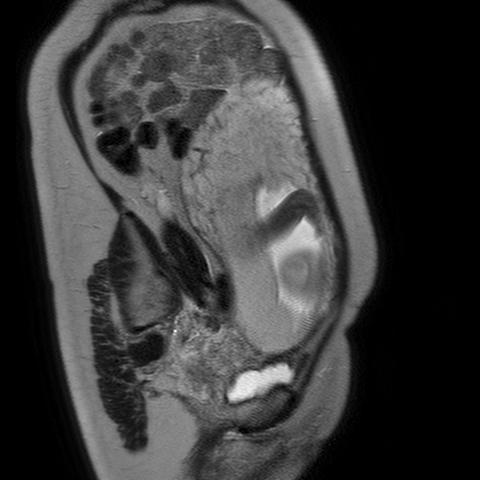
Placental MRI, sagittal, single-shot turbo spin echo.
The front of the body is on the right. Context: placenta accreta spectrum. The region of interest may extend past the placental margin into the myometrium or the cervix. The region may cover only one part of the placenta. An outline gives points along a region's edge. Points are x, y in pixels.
{"placental region of interest": "outline (241, 89) (226, 92) (204, 117) (178, 165) (179, 176) (188, 220) (231, 279) (235, 329) (261, 351) (281, 353) (312, 328) (277, 301) (266, 253) (246, 246) (254, 222) (250, 197) (257, 185) (282, 173) (264, 123)"}
The region takes up about 7% of the picture's area.